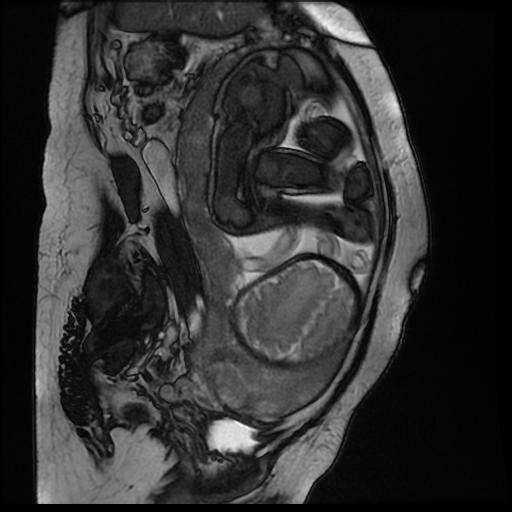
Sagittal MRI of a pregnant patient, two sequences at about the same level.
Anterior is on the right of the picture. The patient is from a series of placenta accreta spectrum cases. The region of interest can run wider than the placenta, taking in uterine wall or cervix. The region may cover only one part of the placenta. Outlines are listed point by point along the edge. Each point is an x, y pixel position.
Image 1, balanced turbo field echo: placenta accreta region of interest, outline 237,48 219,59 182,118 176,171 181,210 204,281 203,362 211,393 224,408 266,426 316,399 335,377 352,343 314,364 280,369 259,366 228,340 228,292 236,271 230,251 204,214 202,191 211,97 216,80 244,53.
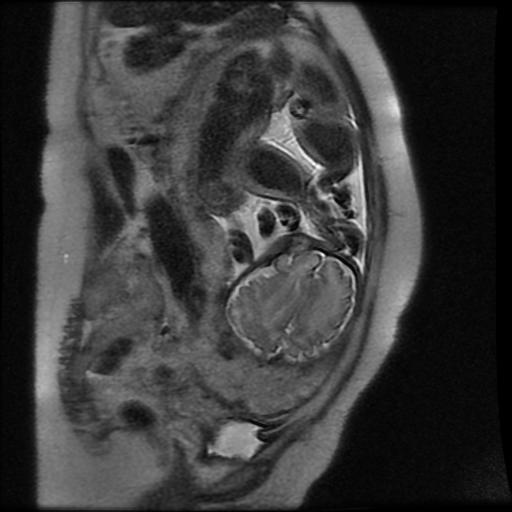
Image 2, single-shot turbo spin echo (ssh-TSE): region of interest, outline 223,50 200,67 168,117 169,192 193,248 204,298 186,344 192,369 221,402 254,417 271,417 318,391 340,360 350,333 317,361 293,365 255,359 240,351 226,331 222,302 228,252 217,226 202,213 194,182 203,110.